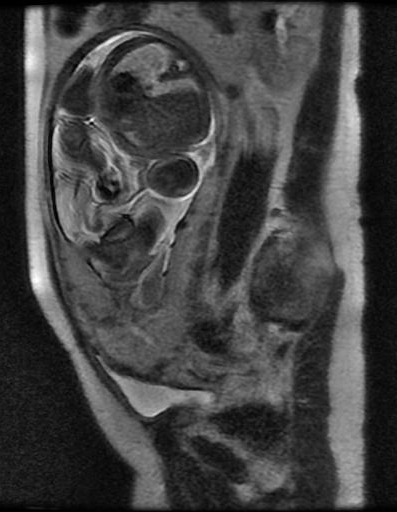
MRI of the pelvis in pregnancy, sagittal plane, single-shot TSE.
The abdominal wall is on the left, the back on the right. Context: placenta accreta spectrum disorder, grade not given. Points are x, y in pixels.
Maternal bowel: (200, 33).
Maternal kidney: (291, 65).
Paraspinal muscle: (315, 121).
Iliopsoas muscle: (243, 209).
Gluteal muscle: (312, 356).
Placenta: (144, 357).
Pubic bone: (184, 475).